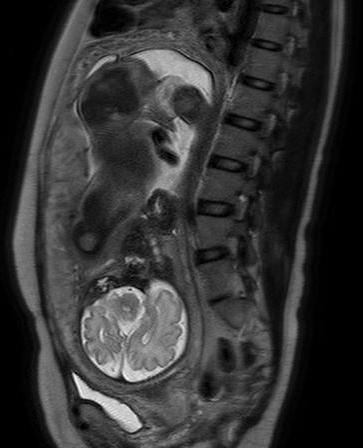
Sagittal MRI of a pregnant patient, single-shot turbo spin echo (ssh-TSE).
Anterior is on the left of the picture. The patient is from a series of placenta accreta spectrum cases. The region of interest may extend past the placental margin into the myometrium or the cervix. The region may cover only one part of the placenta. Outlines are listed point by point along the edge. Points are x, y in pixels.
Placental region of interest: outline (68, 101) (85, 153) (82, 185) (63, 221) (79, 285) (75, 326) (82, 358) (103, 380) (131, 391) (158, 386) (174, 373) (188, 376) (192, 400) (184, 420) (165, 422) (131, 394) (88, 380) (66, 354) (48, 302) (42, 237) (46, 142).
The region spans about 70% of the picture's height.